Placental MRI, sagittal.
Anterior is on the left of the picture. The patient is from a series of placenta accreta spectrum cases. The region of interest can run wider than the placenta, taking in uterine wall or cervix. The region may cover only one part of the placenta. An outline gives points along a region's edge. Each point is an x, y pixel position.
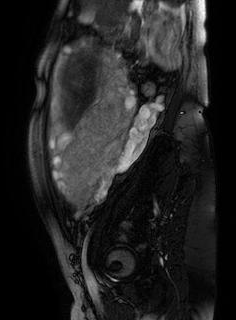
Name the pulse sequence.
BTFE (balanced gradient echo).
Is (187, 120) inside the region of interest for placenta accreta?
No, it is outside.
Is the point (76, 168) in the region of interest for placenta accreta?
Yes.
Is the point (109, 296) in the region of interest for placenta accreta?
No, it lies outside the region.
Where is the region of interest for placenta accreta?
Region of interest for placenta accreta: outline (108, 50) (118, 56) (128, 77) (134, 97) (133, 118) (101, 200) (87, 211) (75, 213) (59, 198) (48, 173) (46, 120) (51, 90) (54, 81) (64, 130) (72, 131) (97, 99) (97, 84).